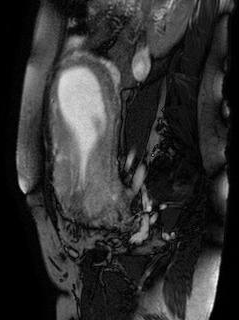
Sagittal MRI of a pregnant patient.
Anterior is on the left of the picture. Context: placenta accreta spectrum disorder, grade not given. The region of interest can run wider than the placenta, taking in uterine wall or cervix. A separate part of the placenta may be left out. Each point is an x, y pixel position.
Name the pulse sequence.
Balanced turbo field echo.
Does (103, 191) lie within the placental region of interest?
Yes, it is inside.
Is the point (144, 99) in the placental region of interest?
No.